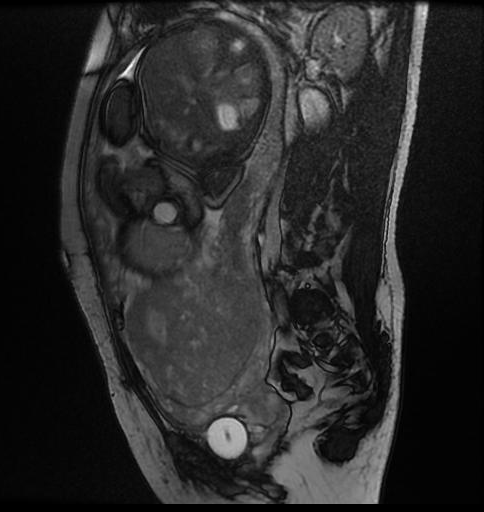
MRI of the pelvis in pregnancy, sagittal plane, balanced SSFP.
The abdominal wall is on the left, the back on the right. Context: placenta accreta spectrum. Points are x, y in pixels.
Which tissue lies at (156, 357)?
Placenta.
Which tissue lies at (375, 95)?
Paraspinal muscle.
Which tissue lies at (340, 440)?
Rectum or sigmoid colon.
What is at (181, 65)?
Fetal trunk.
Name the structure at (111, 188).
Fetal limb.